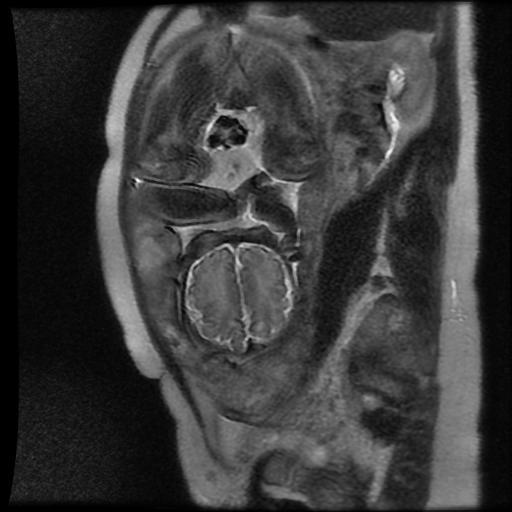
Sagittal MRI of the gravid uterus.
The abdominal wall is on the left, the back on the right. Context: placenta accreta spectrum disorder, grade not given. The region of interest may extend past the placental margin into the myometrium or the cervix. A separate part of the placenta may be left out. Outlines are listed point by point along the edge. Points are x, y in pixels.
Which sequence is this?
Single-shot turbo spin echo.
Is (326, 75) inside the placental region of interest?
No, it is outside.
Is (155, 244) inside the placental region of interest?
Yes, it lies within the region.
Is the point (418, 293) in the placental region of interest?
No, it lies outside the region.
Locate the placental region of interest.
Placental region of interest: outline 326,171 324,215 314,261 311,341 303,369 288,397 267,418 233,416 196,385 150,317 128,226 131,200 176,237 175,310 192,340 226,363 244,364 268,355 291,335 300,268 297,188.